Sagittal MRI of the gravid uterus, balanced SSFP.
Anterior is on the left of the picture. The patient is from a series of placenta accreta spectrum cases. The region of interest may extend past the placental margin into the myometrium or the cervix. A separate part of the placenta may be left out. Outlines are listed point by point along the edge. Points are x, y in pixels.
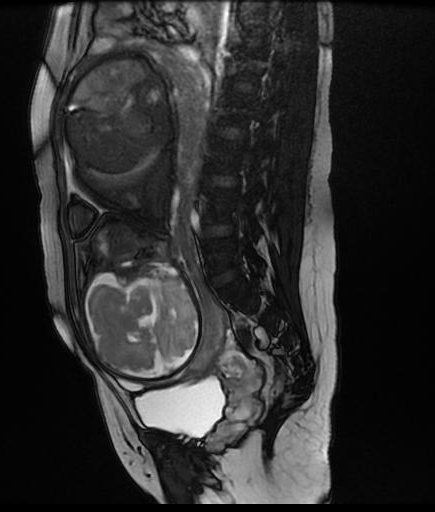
- The placenta accreta region of interest spans about 65% of the picture's height.
- It is at most about 10% as thick as it is long.
Placenta accreta region of interest: outline (149, 39) (166, 44) (188, 56) (204, 84) (207, 142) (187, 216) (201, 273) (220, 301) (225, 315) (222, 347) (214, 364) (201, 375) (191, 379) (180, 379) (190, 370) (199, 353) (204, 340) (206, 315) (175, 235) (177, 212) (183, 192) (178, 181) (178, 157) (183, 133) (182, 104) (174, 74) (154, 48) (143, 41).